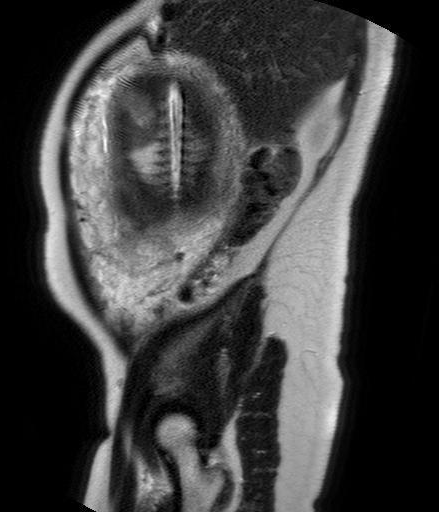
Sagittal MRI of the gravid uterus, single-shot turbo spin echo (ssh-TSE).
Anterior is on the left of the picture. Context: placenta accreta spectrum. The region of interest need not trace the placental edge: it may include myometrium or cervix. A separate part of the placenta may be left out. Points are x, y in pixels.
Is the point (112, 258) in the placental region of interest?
Yes, it is inside.
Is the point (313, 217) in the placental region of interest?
No, it is outside.